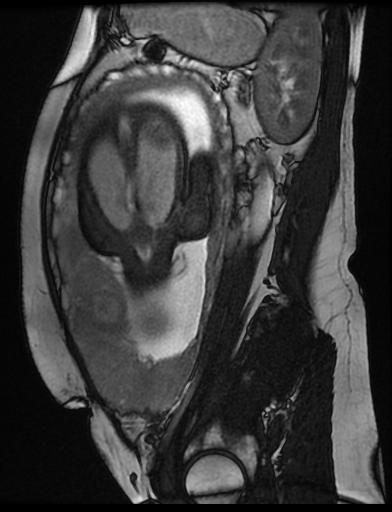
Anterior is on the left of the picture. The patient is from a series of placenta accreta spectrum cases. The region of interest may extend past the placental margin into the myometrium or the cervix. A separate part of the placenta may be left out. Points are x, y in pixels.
MRI of the pelvis in pregnancy, sagittal plane, BTFE (balanced gradient echo).
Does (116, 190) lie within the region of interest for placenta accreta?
No, it lies outside the region.
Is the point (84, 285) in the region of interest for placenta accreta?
Yes, it is inside.
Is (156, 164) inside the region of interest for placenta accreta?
No, it lies outside the region.